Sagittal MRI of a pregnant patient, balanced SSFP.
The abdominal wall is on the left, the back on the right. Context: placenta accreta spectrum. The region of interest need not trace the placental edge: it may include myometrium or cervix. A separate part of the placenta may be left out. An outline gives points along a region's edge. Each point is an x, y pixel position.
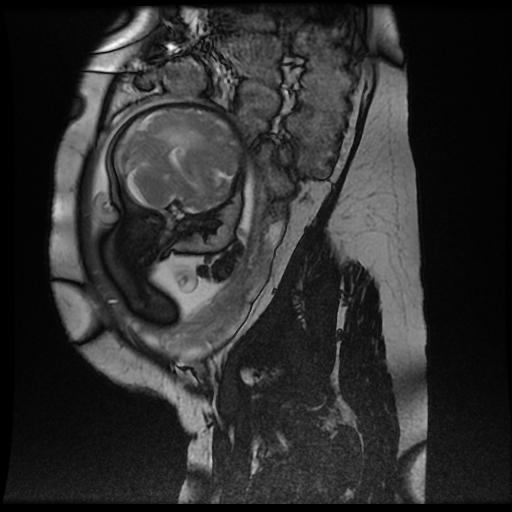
- From top to bottom the region of interest for placenta accreta covers roughly 35% of the picture.
Position of the region of interest for placenta accreta: outline 263,178 283,219 271,265 245,320 195,361 163,353 134,332 125,316 142,325 167,329 194,315 228,281 243,256 254,223 255,194.